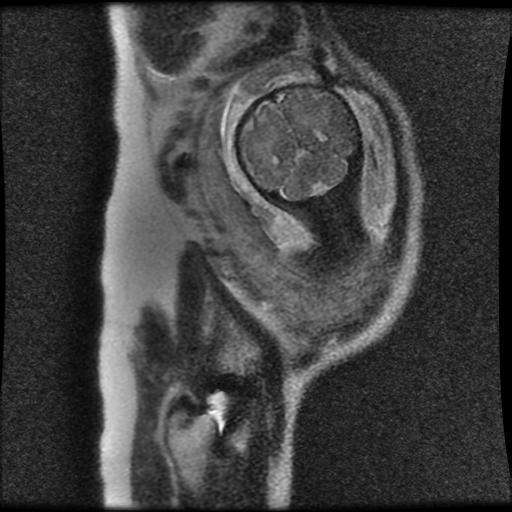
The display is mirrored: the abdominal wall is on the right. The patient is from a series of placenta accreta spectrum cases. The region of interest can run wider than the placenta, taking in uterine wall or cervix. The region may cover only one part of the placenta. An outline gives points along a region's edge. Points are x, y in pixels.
Placental MRI, sagittal, single-shot fast spin echo.
The placental region of interest takes up about 4% of the picture's area.
Placental region of interest: outline 221,90 215,92 202,117 196,158 212,215 244,278 276,319 306,337 332,334 365,314 385,295 392,266 390,247 365,273 344,283 301,281 268,246 246,204 230,186 218,145.